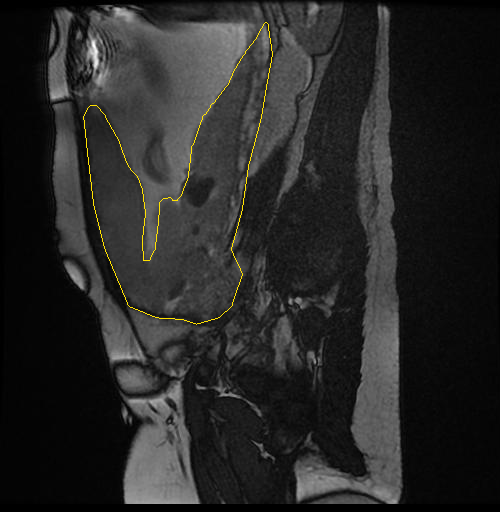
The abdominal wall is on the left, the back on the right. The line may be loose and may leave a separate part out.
Sagittal MRI of a pregnant patient, balanced turbo field echo, with an outline drawn in.
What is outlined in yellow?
The placental region of interest. It takes up about 9% of the picture's area. It spans about 60% of the picture's height.